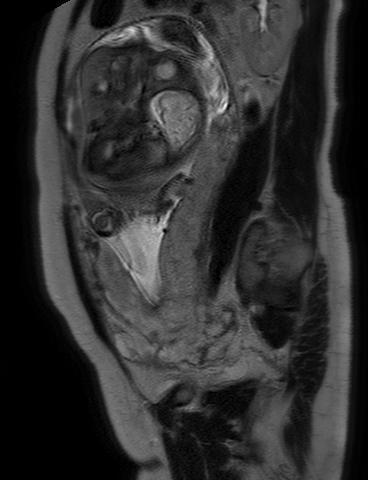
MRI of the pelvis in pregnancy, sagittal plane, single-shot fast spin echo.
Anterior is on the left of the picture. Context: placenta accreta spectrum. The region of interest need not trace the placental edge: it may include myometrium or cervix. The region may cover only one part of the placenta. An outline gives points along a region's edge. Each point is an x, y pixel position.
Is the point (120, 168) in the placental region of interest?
No, it lies outside the region.
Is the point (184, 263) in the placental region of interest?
Yes, it is inside.
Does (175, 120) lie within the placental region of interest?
No, it lies outside the region.
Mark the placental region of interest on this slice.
Placental region of interest: outline 233,95 236,153 206,241 214,305 199,355 172,366 132,360 115,347 93,308 74,242 71,204 79,202 88,229 114,255 149,309 160,308 165,300 161,249 169,225 200,146.